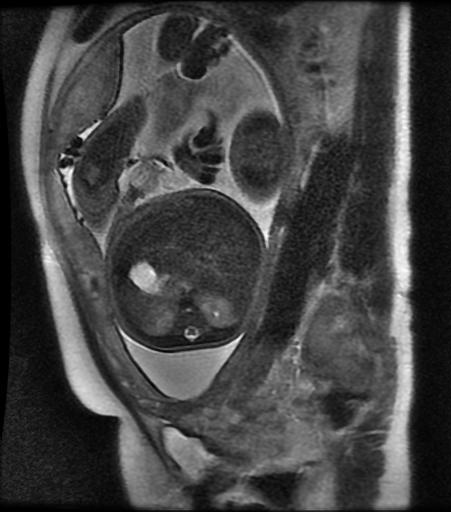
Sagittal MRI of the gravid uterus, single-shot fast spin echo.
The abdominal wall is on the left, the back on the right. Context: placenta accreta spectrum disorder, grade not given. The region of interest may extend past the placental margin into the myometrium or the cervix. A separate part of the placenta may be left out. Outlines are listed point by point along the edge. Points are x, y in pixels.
Position of the region of interest for placenta accreta: outline 120,24 120,84 97,115 63,145 59,164 59,179 71,210 93,239 99,256 103,297 110,321 140,371 162,392 177,400 198,399 211,387 240,345 244,344 246,349 227,380 217,405 170,420 135,402 112,373 86,314 51,213 46,176 53,114 63,87 81,59.
The region fills about 6% of the picture.